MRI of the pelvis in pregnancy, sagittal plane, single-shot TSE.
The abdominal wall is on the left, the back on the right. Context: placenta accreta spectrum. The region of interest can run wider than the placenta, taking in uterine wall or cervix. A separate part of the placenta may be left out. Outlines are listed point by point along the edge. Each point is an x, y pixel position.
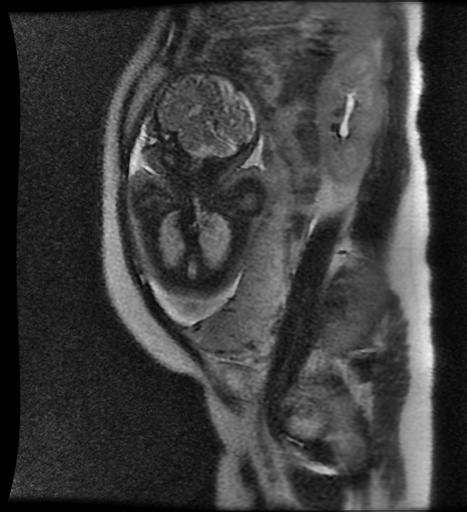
The placenta accreta region of interest fills about 4% of the picture.
{"placenta accreta region of interest": "outline 271,132 292,172 288,289 266,358 241,363 197,347 183,332 189,323 218,313 235,293 258,236 272,215 276,180 266,161 265,146"}